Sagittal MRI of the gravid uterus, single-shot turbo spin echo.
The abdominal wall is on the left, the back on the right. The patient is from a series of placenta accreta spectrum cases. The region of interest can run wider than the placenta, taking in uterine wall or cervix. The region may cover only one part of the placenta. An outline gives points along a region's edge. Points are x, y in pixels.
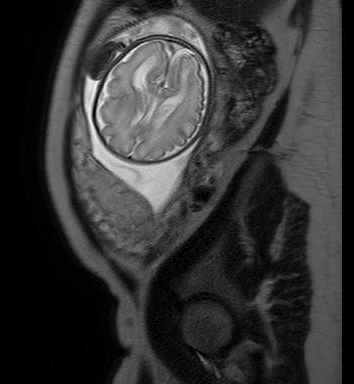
- The region of interest for placenta accreta fills about 3% of the picture.
Position of the region of interest for placenta accreta: outline 82,158 89,158 147,202 154,233 143,250 126,251 90,221 70,173.